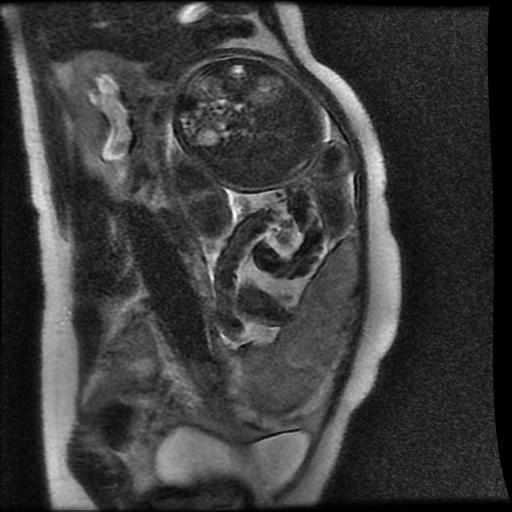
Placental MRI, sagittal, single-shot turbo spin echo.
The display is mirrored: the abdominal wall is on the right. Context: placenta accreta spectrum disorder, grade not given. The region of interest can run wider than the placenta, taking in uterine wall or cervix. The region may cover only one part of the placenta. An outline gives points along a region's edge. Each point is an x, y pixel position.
Position of the placenta accreta region of interest: outline 353,232 307,287 275,342 234,353 227,381 237,418 284,420 320,408 334,392 362,301 362,257.
- The region takes up about 5% of the picture's area.